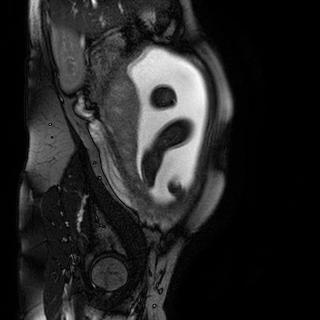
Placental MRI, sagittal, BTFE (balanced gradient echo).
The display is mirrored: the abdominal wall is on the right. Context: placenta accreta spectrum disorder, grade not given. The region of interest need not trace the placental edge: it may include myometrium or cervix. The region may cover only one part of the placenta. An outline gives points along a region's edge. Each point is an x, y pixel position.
Measurements: The placental region of interest fills about 6% of the picture. It is at most about 25% as thick as it is long.
Placental region of interest: outline 124,60 112,70 104,105 100,114 89,123 89,129 99,151 101,167 117,196 139,212 141,223 157,225 164,233 185,213 193,196 187,195 173,204 155,205 141,193 141,183 133,161 137,95 125,72.